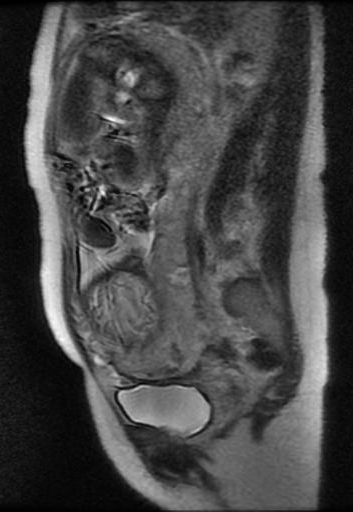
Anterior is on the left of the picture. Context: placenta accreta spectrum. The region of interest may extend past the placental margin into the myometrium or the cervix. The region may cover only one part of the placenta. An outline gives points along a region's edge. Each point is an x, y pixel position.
Sagittal MRI of a pregnant patient, single-shot TSE.
{"placental region of interest": "outline (191, 178) (195, 178) (193, 241) (210, 345) (194, 372) (168, 380) (140, 381) (122, 373) (116, 364) (160, 344) (165, 317) (153, 269) (152, 243) (160, 207) (174, 187)"}
The region spans about 40% of the picture's height. It takes up about 5% of the picture's area.